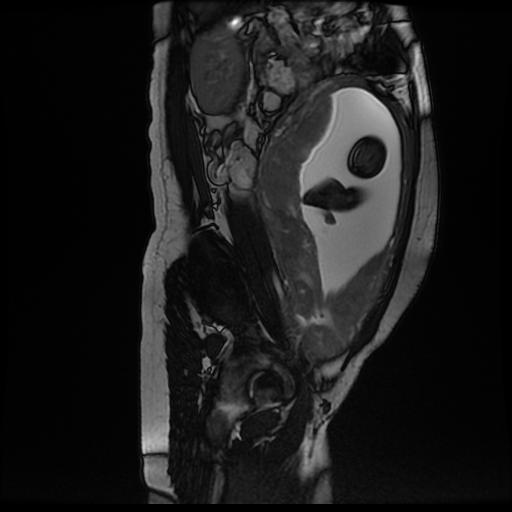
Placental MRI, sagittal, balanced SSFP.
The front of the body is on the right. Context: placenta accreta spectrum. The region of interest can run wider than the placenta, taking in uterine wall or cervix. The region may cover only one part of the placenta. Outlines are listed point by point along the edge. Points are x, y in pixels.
Measurements: The placental region of interest takes up about 6% of the picture's area.
Position of the placental region of interest: outline (311, 90) (291, 102) (269, 128) (259, 149) (260, 186) (255, 199) (280, 273) (282, 311) (290, 341) (301, 356) (322, 361) (337, 355) (362, 330) (384, 290) (395, 256) (395, 238) (369, 260) (347, 289) (333, 291) (321, 301) (314, 245) (300, 217) (297, 168) (326, 129) (331, 103).